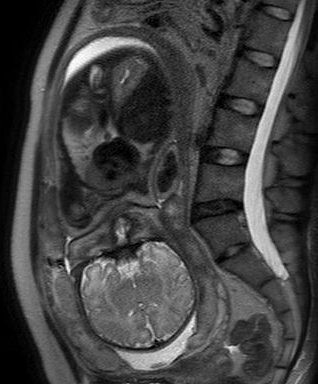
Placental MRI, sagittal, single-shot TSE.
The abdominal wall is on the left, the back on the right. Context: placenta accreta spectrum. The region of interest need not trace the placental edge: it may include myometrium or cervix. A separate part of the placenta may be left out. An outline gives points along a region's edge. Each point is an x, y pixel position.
{"region of interest for placenta accreta": "outline 184,191 187,226 219,274 230,302 229,326 219,347 231,362 222,379 205,383 105,375 84,361 67,341 52,312 50,293 54,282 61,268 88,329 130,368 162,370 175,364 186,353 192,337 198,313 199,285 162,212 165,202"}
The region takes up about 7% of the picture's area. From top to bottom the region covers roughly 50% of the picture.